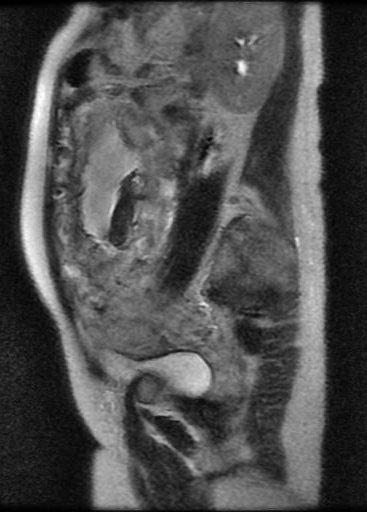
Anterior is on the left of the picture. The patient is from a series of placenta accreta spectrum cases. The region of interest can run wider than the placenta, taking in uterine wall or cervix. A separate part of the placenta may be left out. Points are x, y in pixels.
Placental MRI, sagittal, single-shot fast spin echo.
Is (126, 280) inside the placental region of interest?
Yes, it lies within the region.
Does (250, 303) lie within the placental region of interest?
No, it lies outside the region.
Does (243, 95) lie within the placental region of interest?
No, it lies outside the region.